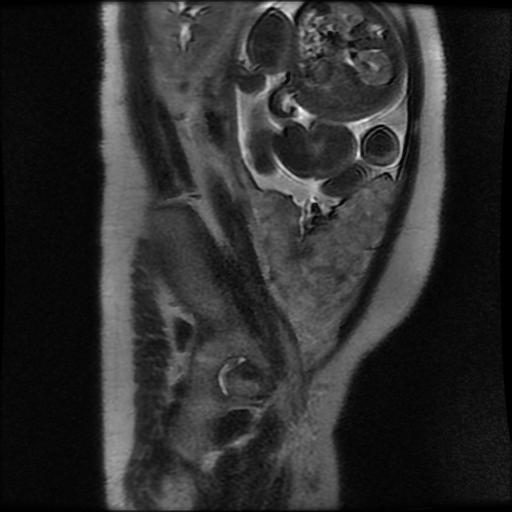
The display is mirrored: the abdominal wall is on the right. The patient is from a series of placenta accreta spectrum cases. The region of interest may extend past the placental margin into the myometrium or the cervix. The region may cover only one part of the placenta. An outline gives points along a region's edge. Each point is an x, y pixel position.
MRI of the pelvis in pregnancy, sagittal plane, single-shot TSE.
Position of the placental region of interest: outline 391,175 349,196 297,240 296,210 248,189 260,260 299,330 322,333 347,312 387,224 395,197.
The region takes up about 5% of the picture's area.